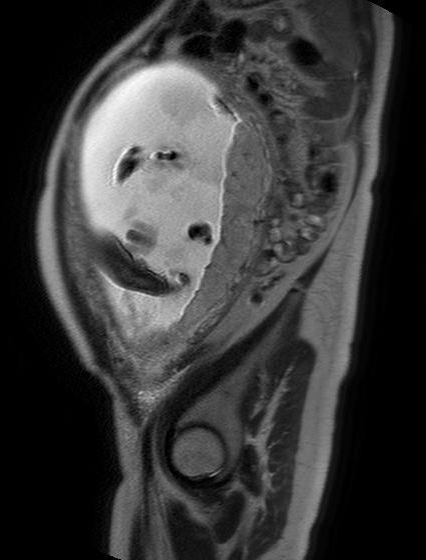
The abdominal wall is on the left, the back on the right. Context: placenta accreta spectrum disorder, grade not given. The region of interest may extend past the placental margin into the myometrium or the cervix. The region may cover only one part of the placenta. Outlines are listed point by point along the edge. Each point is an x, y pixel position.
MRI of the pelvis in pregnancy, sagittal plane, single-shot turbo spin echo.
{"placenta accreta region of interest": "outline 242,121 258,127 274,179 252,268 235,299 189,354 160,380 140,383 114,370 111,346 128,345 169,329 182,319 195,297 223,235 228,153"}
The region is at most about 15% as thick as it is long.